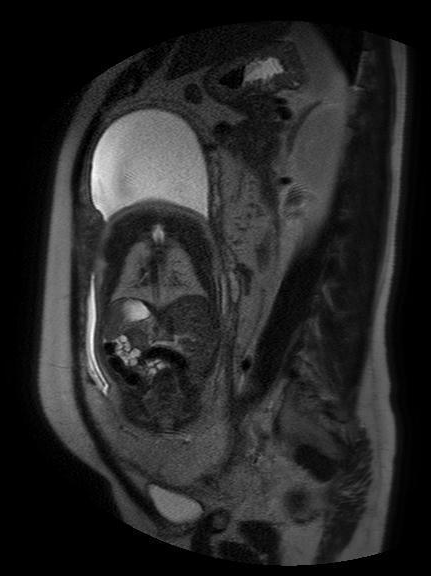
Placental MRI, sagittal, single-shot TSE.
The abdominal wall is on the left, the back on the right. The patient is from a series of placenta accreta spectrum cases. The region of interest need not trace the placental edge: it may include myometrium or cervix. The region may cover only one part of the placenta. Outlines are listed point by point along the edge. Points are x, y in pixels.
{"placental region of interest": "outline (229, 368) (228, 446) (223, 464) (208, 478) (185, 487) (157, 483) (107, 440) (94, 418) (84, 377) (97, 388) (128, 437) (186, 442) (209, 422)"}
The region spans about 20% of the picture's height. It fills about 2% of the picture.